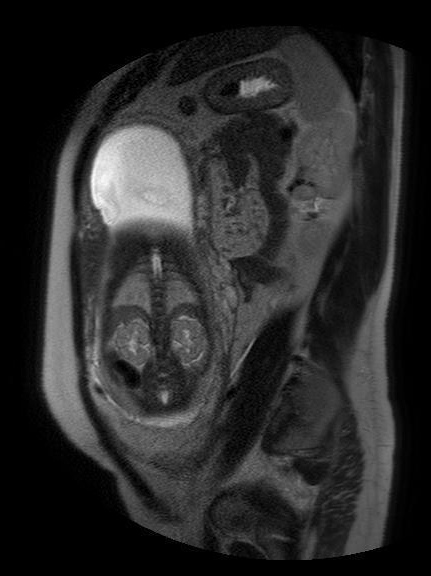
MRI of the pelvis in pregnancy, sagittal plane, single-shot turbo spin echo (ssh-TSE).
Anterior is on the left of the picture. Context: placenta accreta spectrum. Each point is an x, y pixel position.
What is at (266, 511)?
Femoral head.
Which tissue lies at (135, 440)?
Placenta.
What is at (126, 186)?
Amniotic fluid.
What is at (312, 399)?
Gluteal muscle.
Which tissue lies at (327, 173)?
Maternal kidney.